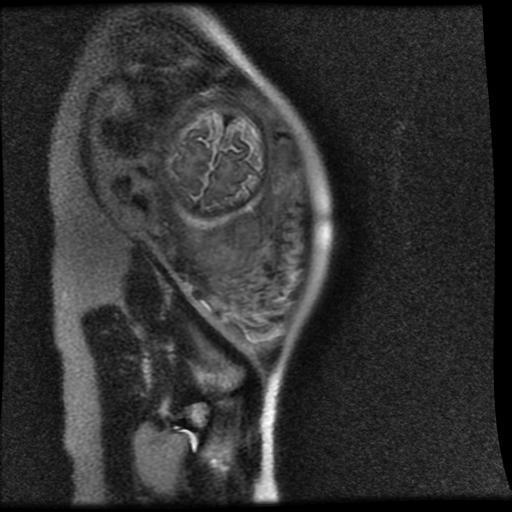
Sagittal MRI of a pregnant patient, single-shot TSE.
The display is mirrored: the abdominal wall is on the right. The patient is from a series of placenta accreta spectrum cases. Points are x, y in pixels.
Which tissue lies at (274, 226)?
Placenta.
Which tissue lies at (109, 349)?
Hip bone.
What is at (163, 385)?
Iliopsoas muscle.